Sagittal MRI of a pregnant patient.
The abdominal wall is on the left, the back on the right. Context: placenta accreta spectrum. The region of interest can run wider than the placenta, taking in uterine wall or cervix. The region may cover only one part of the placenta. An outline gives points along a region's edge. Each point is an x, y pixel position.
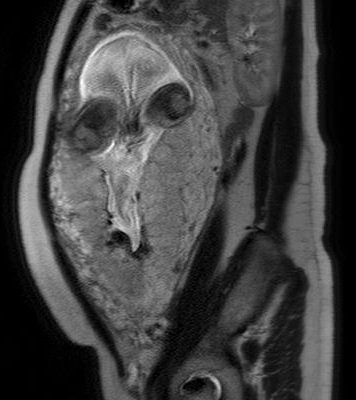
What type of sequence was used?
Single-shot turbo spin echo.
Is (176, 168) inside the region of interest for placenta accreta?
Yes.
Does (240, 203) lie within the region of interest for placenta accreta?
No.
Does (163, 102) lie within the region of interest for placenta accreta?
No, it lies outside the region.
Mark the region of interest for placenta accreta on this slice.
Region of interest for placenta accreta: outline (211, 107) (222, 165) (215, 201) (167, 303) (156, 342) (139, 344) (110, 323) (63, 251) (47, 197) (50, 158) (59, 136) (98, 172) (106, 193) (110, 243) (139, 261) (146, 253) (138, 192) (146, 164) (164, 135).